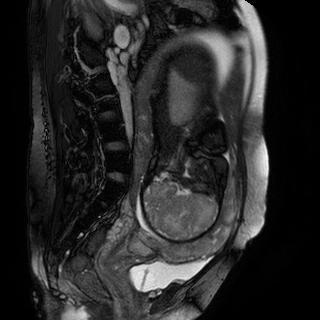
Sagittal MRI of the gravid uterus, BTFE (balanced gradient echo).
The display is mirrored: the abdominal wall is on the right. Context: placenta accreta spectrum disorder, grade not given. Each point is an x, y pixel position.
Position of the maternal bowel: (182, 18) and (226, 20).
Position of the maternal vertebral body: (91, 52).
Position of the fetal brain: (204, 211).
Position of the rectum or sigmoid colon: (86, 283).